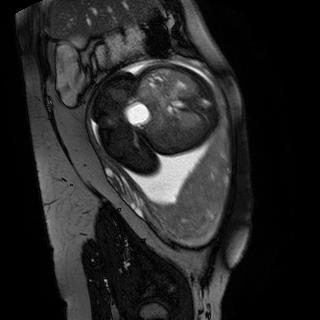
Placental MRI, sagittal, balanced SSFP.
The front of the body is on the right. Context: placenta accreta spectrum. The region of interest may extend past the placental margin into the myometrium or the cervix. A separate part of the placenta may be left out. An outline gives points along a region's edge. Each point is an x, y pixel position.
{"placental region of interest": "outline 227,123 184,182 175,203 144,200 147,218 165,242 199,249 215,236 226,206 231,169 232,143"}
The region fills about 5% of the picture.